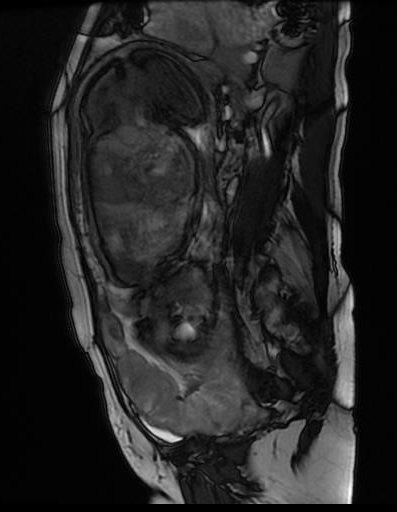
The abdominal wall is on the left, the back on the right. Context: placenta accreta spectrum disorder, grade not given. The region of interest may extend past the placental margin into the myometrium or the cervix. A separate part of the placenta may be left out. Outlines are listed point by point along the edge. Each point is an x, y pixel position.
MRI of the pelvis in pregnancy, sagittal plane, balanced SSFP.
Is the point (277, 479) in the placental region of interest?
No.
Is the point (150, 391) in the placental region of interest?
Yes.
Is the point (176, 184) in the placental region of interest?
No.
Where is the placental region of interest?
Placental region of interest: outline 103,287 120,322 126,349 139,354 146,364 168,372 181,395 200,385 199,365 218,327 229,320 247,389 265,412 256,430 240,436 203,432 176,435 147,423 129,403 106,350 97,304.